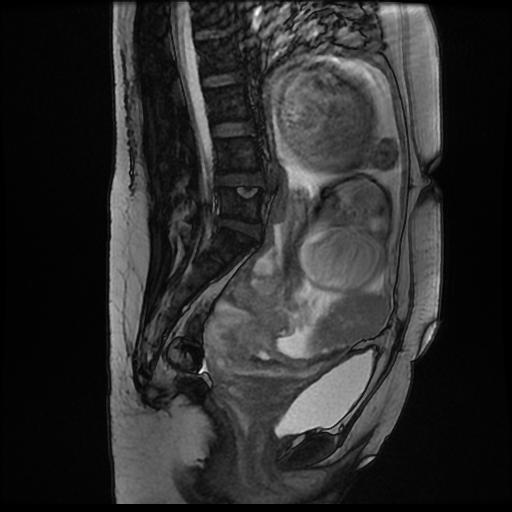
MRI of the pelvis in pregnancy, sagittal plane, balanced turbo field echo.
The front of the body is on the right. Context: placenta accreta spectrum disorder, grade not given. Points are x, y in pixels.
Maternal vertebral body: (227, 148).
Cervix: (267, 396).
Pubic bone: (316, 444).
Subcutaneous fat: (165, 479).